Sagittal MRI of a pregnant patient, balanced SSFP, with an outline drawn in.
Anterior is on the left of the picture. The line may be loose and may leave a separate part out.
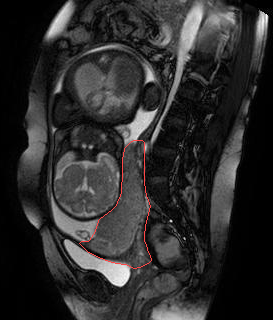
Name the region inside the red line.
The placenta accreta region of interest. At its thickest the region measures about 40% of its long extent. It spans about 40% of the picture's height.